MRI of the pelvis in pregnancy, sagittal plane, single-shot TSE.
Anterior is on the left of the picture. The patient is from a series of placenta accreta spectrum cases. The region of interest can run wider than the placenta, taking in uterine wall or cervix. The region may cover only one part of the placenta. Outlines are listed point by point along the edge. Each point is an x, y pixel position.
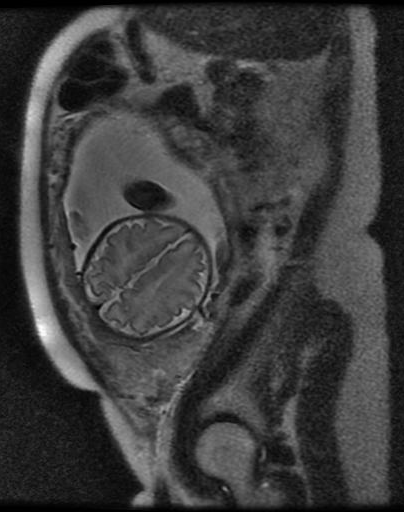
Position of the placenta accreta region of interest: outline 65,223 80,292 104,330 141,345 193,319 214,322 207,352 167,397 143,401 119,390 91,358 62,289 58,250.
Measurements: The region fills about 4% of the picture. From top to bottom the region covers roughly 35% of the picture.